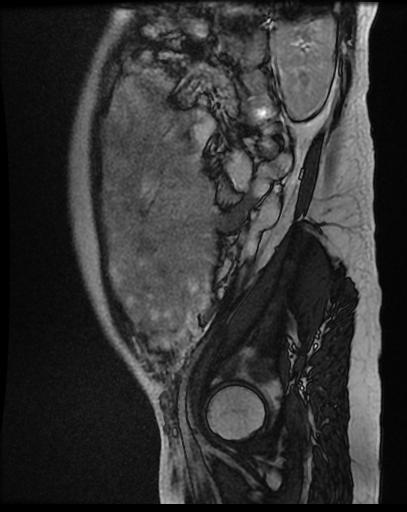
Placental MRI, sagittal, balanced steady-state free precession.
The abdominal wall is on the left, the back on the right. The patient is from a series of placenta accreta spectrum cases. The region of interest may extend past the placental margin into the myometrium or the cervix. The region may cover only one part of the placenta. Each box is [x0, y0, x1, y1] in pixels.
Position of the placental region of interest: box [102, 79, 222, 347].
At its thickest the region measures about 45% of its long extent.